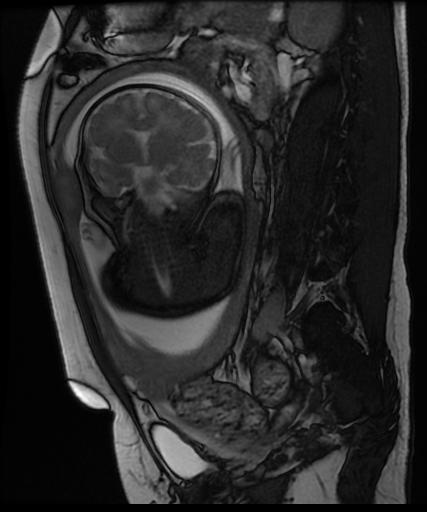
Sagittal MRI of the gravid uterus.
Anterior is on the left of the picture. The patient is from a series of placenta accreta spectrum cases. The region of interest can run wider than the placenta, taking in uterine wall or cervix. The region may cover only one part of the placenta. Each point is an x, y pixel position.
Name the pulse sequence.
Balanced turbo field echo.
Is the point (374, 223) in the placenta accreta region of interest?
No.
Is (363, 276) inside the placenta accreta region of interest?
No, it is outside.